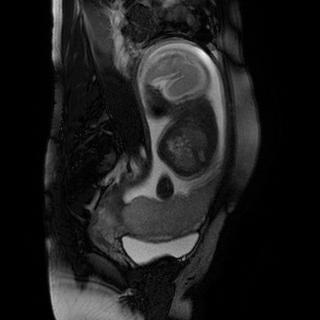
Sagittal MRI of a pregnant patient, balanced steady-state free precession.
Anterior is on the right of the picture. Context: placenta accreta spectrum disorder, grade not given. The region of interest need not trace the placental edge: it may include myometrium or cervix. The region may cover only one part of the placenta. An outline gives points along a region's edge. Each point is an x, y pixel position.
The region of interest for placenta accreta spans about 20% of the picture's height.
Position of the region of interest for placenta accreta: outline 221,174 188,197 175,197 169,203 136,198 125,204 117,186 99,204 90,224 93,236 111,245 124,234 166,239 193,232 207,213.